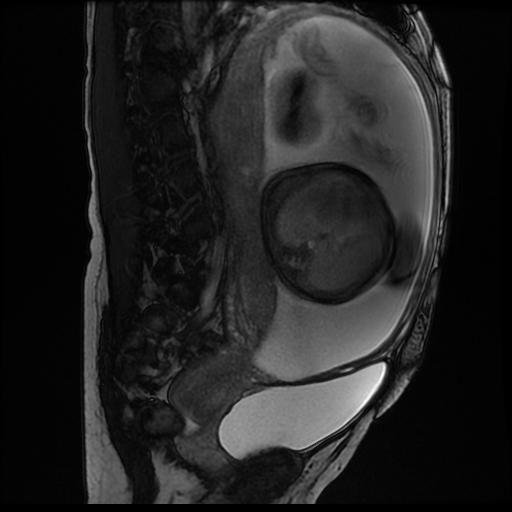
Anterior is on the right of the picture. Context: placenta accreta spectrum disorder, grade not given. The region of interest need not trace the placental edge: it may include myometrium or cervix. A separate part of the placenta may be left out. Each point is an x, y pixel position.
Placental MRI, sagittal, balanced SSFP.
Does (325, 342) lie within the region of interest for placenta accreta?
No.
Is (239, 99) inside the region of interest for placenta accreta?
Yes, it is inside.